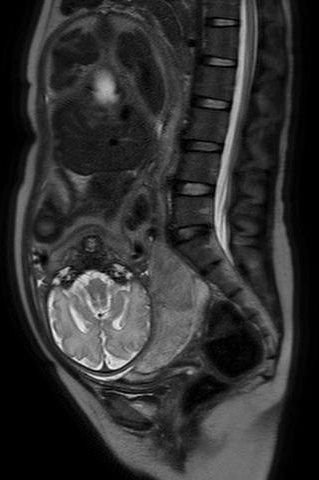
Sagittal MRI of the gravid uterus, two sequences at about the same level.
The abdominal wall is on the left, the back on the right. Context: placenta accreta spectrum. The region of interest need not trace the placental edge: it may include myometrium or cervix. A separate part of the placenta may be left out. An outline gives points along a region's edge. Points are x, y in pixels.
Image 1, single-shot turbo spin echo: placenta accreta region of interest, outline (159, 39) (179, 73) (180, 87) (174, 138) (163, 178) (162, 236) (171, 251) (208, 287) (196, 340) (196, 351) (205, 362) (198, 368) (175, 376) (146, 383) (124, 383) (123, 380) (152, 345) (156, 327) (151, 287) (153, 163) (164, 129) (168, 98).
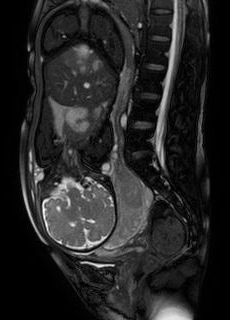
Image 2, balanced SSFP: region of interest, outline (117, 16) (128, 31) (134, 46) (130, 90) (125, 111) (119, 120) (123, 143) (121, 163) (138, 177) (144, 188) (149, 188) (152, 197) (147, 226) (136, 239) (146, 246) (144, 250) (115, 259) (94, 259) (88, 257) (112, 237) (119, 217) (115, 179) (118, 158) (115, 113) (126, 58).